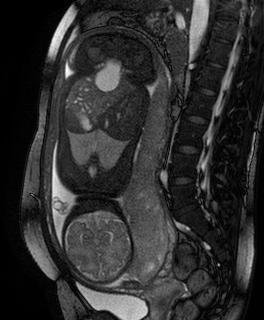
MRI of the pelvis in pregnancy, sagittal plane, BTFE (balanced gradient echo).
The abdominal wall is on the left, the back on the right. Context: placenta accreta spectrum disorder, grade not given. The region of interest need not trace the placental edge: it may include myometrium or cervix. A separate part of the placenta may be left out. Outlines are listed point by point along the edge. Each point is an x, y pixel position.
Position of the region of interest for placenta accreta: outline 163,77 167,83 173,121 159,177 165,188 167,211 175,230 170,268 166,277 183,287 169,305 143,297 141,284 129,274 135,248 124,207 126,195 133,183 153,96.
Measurements: The region is at most about 20% as thick as it is long.